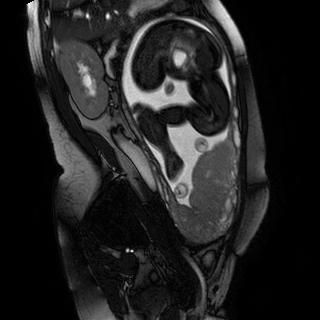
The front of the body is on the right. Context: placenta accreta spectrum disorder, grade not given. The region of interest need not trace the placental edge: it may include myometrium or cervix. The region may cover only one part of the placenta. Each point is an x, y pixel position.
Sagittal MRI of a pregnant patient, balanced SSFP.
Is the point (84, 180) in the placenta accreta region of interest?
No, it is outside.
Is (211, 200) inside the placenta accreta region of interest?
Yes, it is inside.
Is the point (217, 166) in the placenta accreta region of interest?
Yes, it is inside.